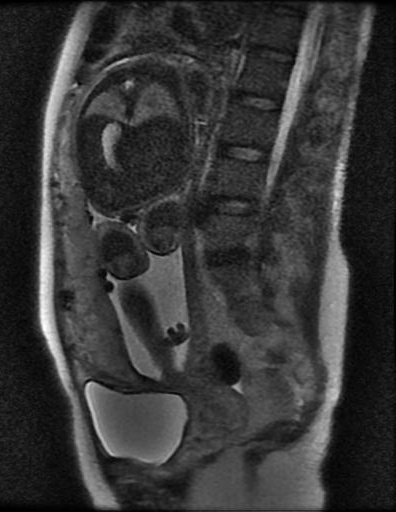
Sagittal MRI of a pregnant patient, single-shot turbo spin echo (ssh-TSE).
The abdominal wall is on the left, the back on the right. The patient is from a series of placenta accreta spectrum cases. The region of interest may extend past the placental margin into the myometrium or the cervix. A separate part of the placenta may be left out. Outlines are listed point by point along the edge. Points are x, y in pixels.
The placental region of interest fills about 5% of the picture.
Position of the placental region of interest: outline 76,88 67,115 70,164 84,196 93,249 110,309 137,372 171,385 177,392 174,393 127,393 113,389 94,380 67,345 58,294 59,248 51,189 51,155 62,111 69,93.